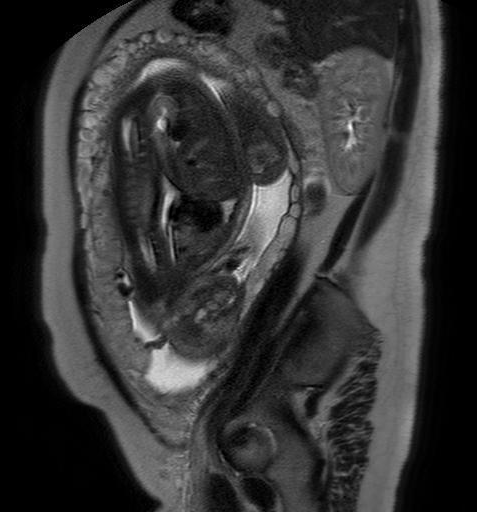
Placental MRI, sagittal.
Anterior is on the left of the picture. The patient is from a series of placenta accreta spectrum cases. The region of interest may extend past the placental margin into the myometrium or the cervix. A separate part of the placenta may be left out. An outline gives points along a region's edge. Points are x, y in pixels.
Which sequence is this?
Single-shot TSE.
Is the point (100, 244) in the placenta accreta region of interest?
Yes, it is inside.
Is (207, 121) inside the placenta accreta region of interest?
No.
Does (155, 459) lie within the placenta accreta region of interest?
No, it lies outside the region.
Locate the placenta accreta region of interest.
Placenta accreta region of interest: outline 102,195 119,244 113,279 130,331 148,356 143,374 113,357 92,318 80,230 88,209.